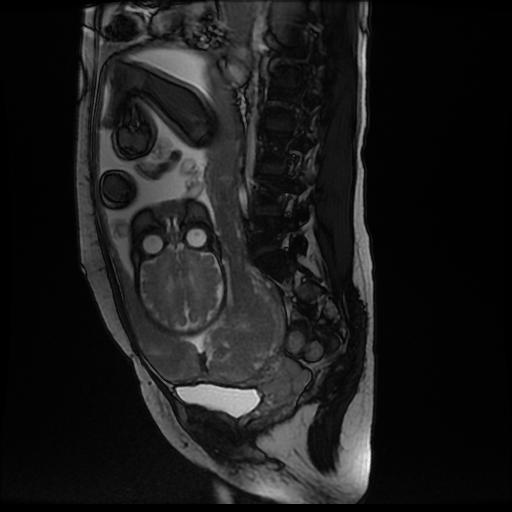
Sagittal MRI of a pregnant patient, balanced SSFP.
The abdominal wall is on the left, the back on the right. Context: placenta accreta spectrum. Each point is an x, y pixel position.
Maternal vertebral body: (291, 83) and (270, 227).
Fetal limb: (171, 99).
Placenta: (218, 171) and (251, 305).
Amniotic fluid: (149, 191).
Fetal brain: (158, 266).
Gluteal muscle: (341, 383) and (323, 437).